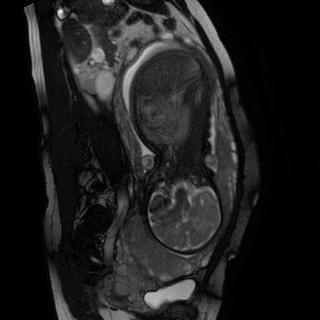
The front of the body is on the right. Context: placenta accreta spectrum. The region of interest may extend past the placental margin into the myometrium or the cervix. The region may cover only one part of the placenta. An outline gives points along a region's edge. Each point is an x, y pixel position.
Sagittal MRI of a pregnant patient, balanced turbo field echo.
From top to bottom the region of interest for placenta accreta covers roughly 50% of the picture.
{"region of interest for placenta accreta": "outline 217,128 217,179 222,200 223,224 213,243 191,259 180,257 172,255 148,239 138,212 130,215 126,223 124,235 134,263 149,281 162,284 206,266 210,255 222,239 232,206 237,163 235,143"}